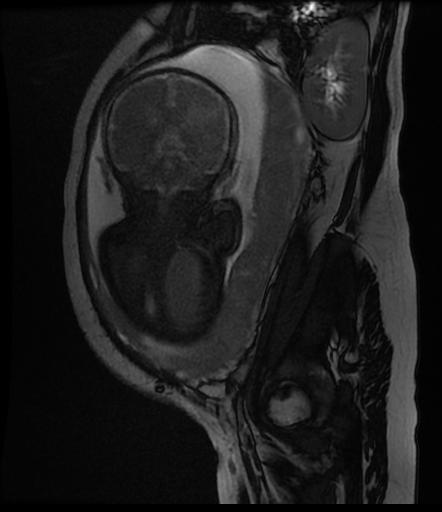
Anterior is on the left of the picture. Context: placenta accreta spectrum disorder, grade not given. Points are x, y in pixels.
Placental MRI, sagittal, balanced steady-state free precession.
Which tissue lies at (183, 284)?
Fetal trunk.
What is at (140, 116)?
Fetal brain.
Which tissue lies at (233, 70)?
Amniotic fluid.
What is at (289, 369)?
Hip bone.
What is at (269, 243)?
Placenta.